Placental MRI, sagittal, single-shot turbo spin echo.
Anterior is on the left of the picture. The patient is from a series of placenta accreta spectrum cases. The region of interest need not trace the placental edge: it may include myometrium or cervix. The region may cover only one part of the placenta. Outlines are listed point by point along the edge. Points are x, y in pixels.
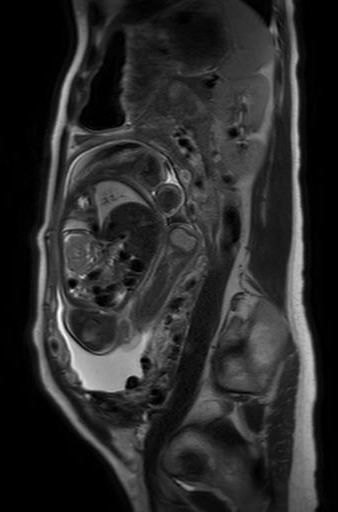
Placental region of interest: outline 197,274 200,282 179,352 171,390 139,424 114,426 90,419 76,392 120,391 125,388 128,378 142,377 153,340 172,299.
Measurements: At its thickest the region measures about 20% of its long extent. It fills about 3% of the picture.